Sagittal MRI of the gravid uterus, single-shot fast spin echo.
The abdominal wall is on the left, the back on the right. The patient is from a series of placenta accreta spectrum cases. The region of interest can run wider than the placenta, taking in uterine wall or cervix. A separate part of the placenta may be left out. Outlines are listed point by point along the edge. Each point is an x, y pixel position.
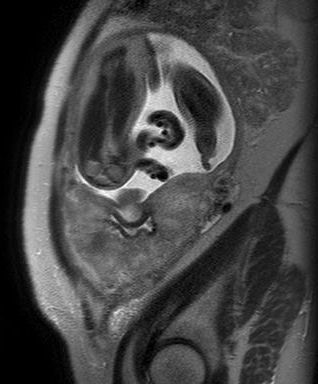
Position of the placental region of interest: outline 233,158 225,186 186,252 147,292 118,305 97,297 69,266 54,218 58,173 96,193 114,233 132,240 154,233 157,219 150,204 163,183 183,173 211,173.
- The region spans about 40% of the picture's height.